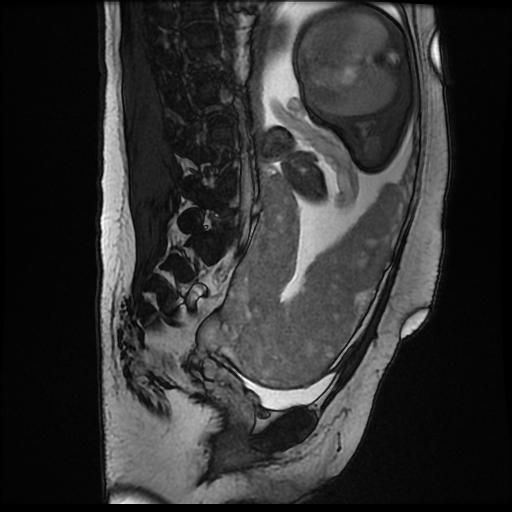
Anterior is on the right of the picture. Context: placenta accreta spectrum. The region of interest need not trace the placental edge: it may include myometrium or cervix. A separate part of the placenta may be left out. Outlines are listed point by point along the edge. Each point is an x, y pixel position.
Sagittal MRI of the gravid uterus, balanced SSFP.
- The region of interest for placenta accreta fills about 9% of the picture.
- From top to bottom the region covers roughly 40% of the picture.
Region of interest for placenta accreta: outline 274,175 260,177 260,225 230,279 215,328 221,350 238,370 270,387 294,388 318,378 344,349 386,271 405,206 400,189 385,184 365,215 314,261 302,289 281,302 281,288 297,267 298,210.